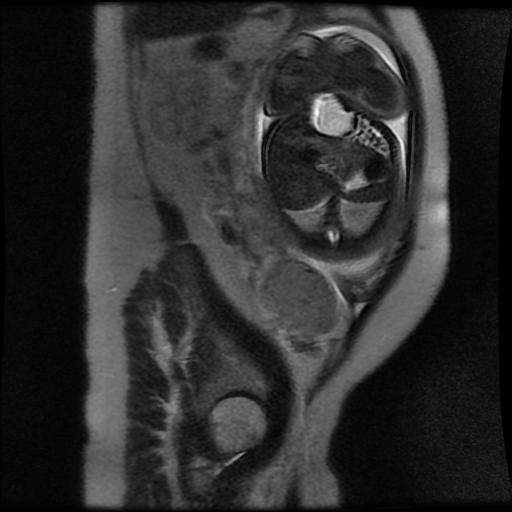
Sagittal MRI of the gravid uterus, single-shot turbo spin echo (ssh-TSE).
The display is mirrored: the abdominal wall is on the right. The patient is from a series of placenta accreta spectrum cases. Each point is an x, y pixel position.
Subcutaneous fat: (124, 179), (120, 262), (403, 302) and (106, 409).
Myometrium: (257, 199).
Placenta: (304, 316).
Gluteal muscle: (142, 442).